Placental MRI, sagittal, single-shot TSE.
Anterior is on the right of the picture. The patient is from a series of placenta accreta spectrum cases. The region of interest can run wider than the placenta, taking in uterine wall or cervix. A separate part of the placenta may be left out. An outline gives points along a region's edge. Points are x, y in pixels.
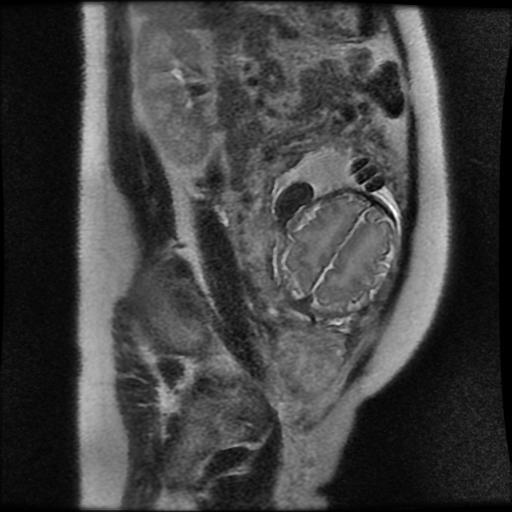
The placental region of interest is at most about 25% as thick as it is long.
Position of the placental region of interest: outline 299,151 260,162 237,192 231,218 251,303 273,355 282,396 304,404 322,395 367,325 335,335 316,323 297,321 278,296 270,272 274,227 268,198 279,175.